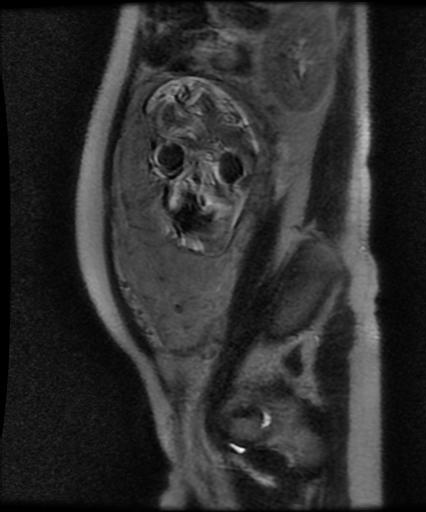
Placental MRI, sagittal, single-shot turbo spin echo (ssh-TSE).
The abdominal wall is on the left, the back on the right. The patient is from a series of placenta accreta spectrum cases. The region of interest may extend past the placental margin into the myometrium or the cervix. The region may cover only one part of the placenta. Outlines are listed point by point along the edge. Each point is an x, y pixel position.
The placenta accreta region of interest fills about 7% of the picture. It spans about 50% of the picture's height.
Placenta accreta region of interest: outline (142, 97) (148, 139) (146, 166) (149, 175) (158, 180) (160, 222) (167, 245) (211, 262) (257, 210) (216, 327) (197, 350) (173, 355) (144, 339) (126, 307) (114, 263) (115, 161) (120, 139).